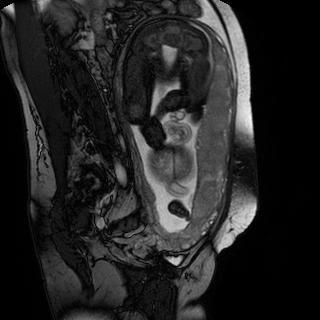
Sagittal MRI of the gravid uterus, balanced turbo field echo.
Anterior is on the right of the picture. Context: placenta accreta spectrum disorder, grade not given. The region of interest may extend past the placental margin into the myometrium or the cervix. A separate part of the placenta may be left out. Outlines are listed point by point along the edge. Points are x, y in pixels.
Measurements: From top to bottom the placenta accreta region of interest covers roughly 70% of the picture.
Placenta accreta region of interest: outline 206,27 213,40 215,68 198,134 198,185 193,211 187,226 178,232 169,234 155,222 153,228 159,246 170,249 190,248 214,223 228,172 232,80 226,48 219,36.